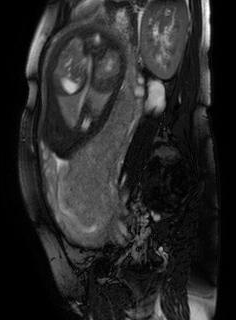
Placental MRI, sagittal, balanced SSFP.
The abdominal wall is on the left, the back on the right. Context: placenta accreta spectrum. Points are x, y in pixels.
Position of the fetal trunk: (104, 85) and (70, 86).
Position of the maternal bowel: (156, 91).
Position of the iliopsoas muscle: (178, 118).
Position of the paraspinal muscle: (190, 146).
Position of the myometrium: (113, 174).
Position of the placenta: (77, 190).